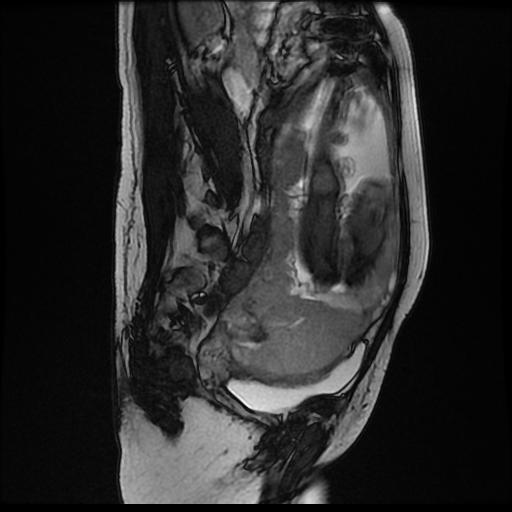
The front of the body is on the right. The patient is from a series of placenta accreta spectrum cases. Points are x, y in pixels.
Placental MRI, sagittal, balanced steady-state free precession.
Position of the paraspinal muscle: (160, 97) and (162, 169).
Position of the iliopsoas muscle: (205, 113).
Position of the placenta: (342, 323).
Position of the gluteal muscle: (154, 387).
Position of the subcutaneous fat: (148, 442) and (210, 462).